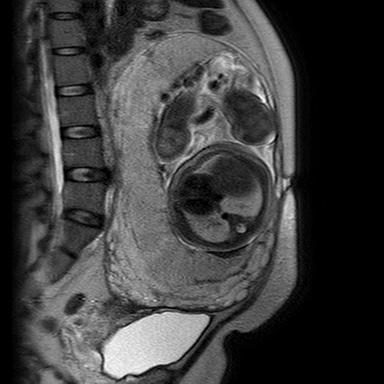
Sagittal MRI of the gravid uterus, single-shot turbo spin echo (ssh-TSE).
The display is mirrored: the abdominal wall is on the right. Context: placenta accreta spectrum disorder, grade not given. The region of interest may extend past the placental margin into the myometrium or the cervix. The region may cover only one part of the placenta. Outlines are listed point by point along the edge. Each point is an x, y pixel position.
From top to bottom the placenta accreta region of interest covers roughly 75% of the picture. It fills about 14% of the picture.
Placenta accreta region of interest: outline 185,34 152,46 114,77 109,90 107,122 116,153 117,185 106,269 114,292 132,307 204,313 232,306 251,291 268,261 276,232 276,201 257,240 244,246 217,252 193,250 175,237 147,138 175,77 222,45.